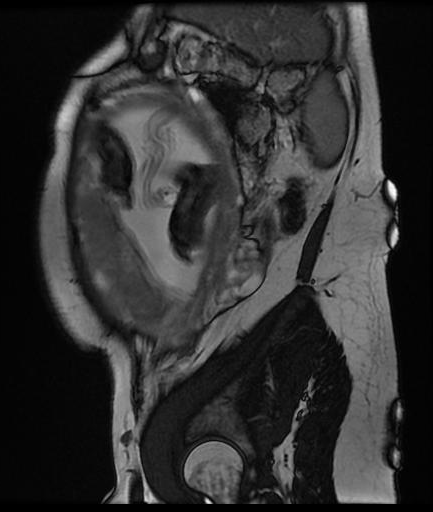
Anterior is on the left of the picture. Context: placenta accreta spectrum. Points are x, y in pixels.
Sagittal MRI of the gravid uterus, balanced steady-state free precession.
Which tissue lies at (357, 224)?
Subcutaneous fat.
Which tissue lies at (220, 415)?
Hip bone.
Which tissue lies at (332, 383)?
Gluteal muscle.
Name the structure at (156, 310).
Placenta.
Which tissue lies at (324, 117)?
Maternal kidney.